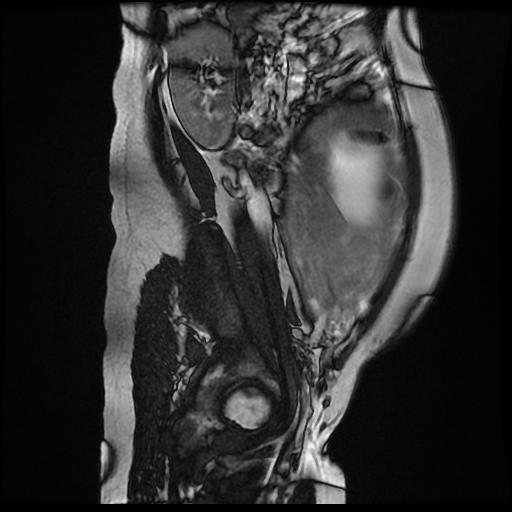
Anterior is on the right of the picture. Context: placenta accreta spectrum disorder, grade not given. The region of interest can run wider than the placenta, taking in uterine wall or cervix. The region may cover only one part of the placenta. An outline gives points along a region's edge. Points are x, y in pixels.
Placental MRI, sagittal, balanced turbo field echo, slices from one side toward the other.
Image 1: placental region of interest, outline 324,120 292,146 282,197 284,246 313,299 362,312 399,220 406,179 382,221 362,229 349,225 326,184.
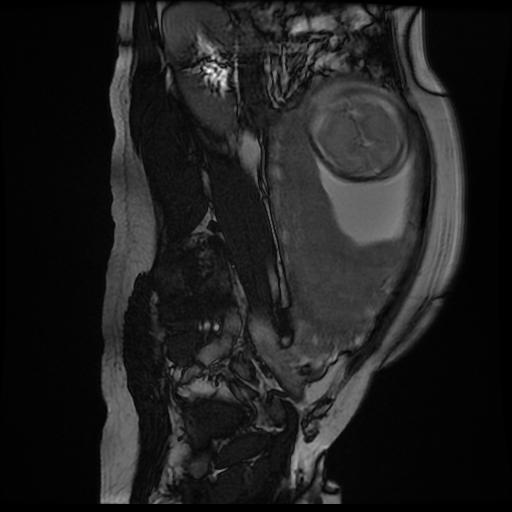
Image 2: region of interest, outline 306,106 283,113 272,130 265,187 284,257 293,349 330,364 363,339 414,240 404,232 393,242 355,246 341,231 317,177.
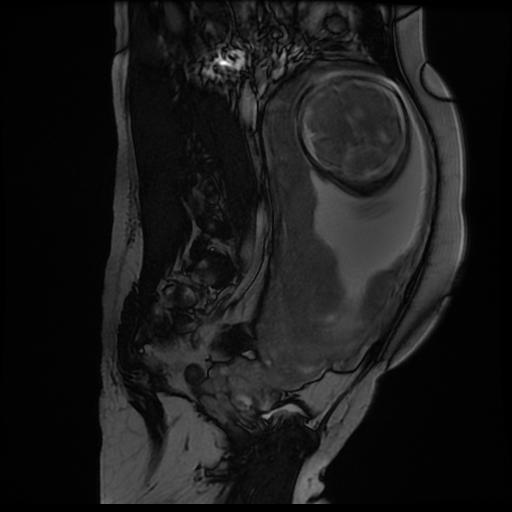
Image 3: region of interest, outline 301,78 276,89 263,107 274,235 253,337 268,377 282,387 358,365 398,306 422,240 373,277 353,316 338,327 326,325 340,290 329,249 312,225 313,192 293,140.
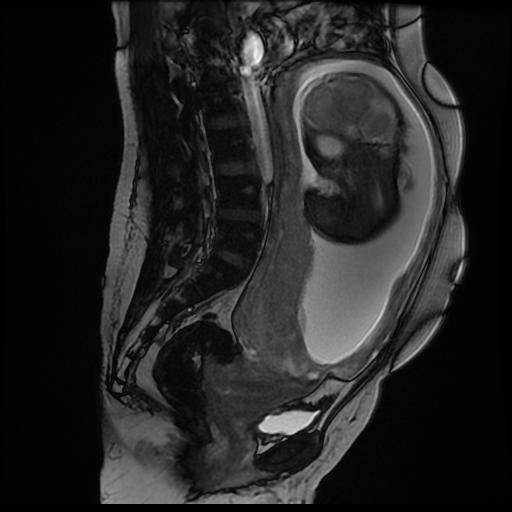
Image 4: region of interest, outline 289,72 275,86 280,143 274,168 273,214 259,260 234,307 233,330 240,336 246,365 203,364 207,397 229,418 283,404 307,393 327,375 347,379 355,374 389,338 410,282 409,274 395,290 384,319 355,354 336,363 315,362 310,357 296,322 299,290 308,263 308,234 301,218.
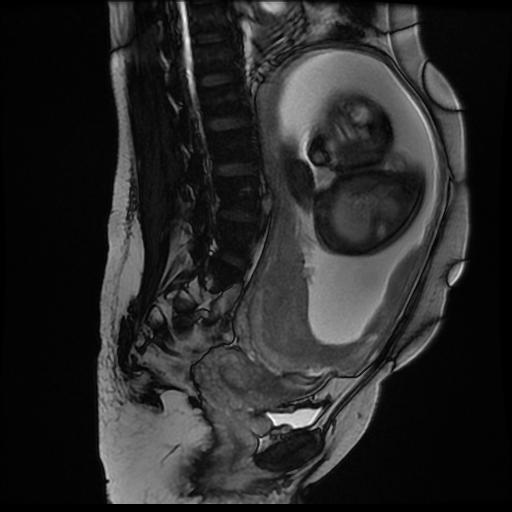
Image 5: region of interest, outline 266,98 262,118 273,167 273,223 238,305 236,330 241,349 226,349 204,358 196,374 209,396 239,409 294,399 317,389 329,374 354,374 378,355 403,315 433,250 449,190 426,237 393,273 381,308 360,339 319,343 311,334 305,313 305,265 273,147 276,107.
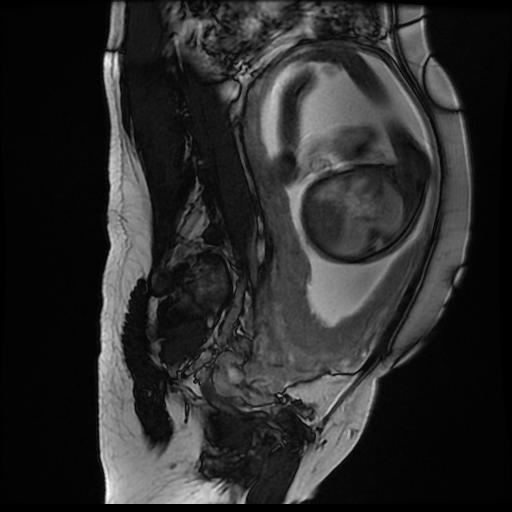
Image 6: region of interest, outline 250,90 244,105 244,141 261,187 270,238 256,295 256,332 273,359 303,369 351,373 366,358 416,277 423,233 389,268 380,293 363,310 334,326 317,323 306,308 306,267 286,200 266,169.
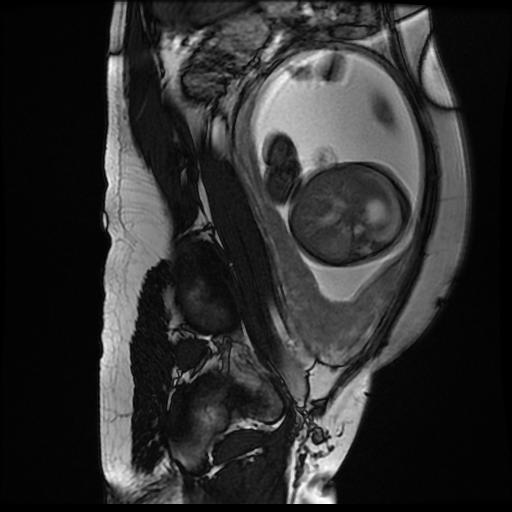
Image 7: region of interest, outline 245,99 233,116 235,165 259,236 270,246 274,282 291,337 323,364 346,363 358,353 396,291 410,244 353,297 329,299 292,245 277,211 267,203 261,178 250,162.